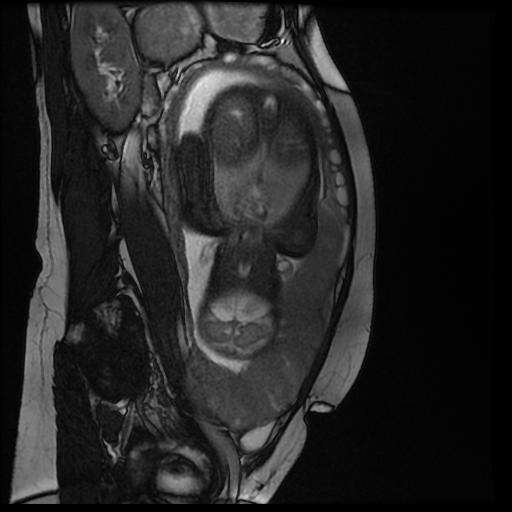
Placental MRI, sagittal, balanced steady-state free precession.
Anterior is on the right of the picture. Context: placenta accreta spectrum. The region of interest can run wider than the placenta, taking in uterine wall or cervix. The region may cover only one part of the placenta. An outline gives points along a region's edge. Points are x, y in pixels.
{"placenta accreta region of interest": "outline 328,203 320,204 314,250 286,283 282,334 267,354 236,373 195,342 190,348 187,390 202,411 234,433 278,416 296,398 329,326 351,231 342,211"}
The region is at most about 25% as thick as it is long. It spans about 45% of the picture's height.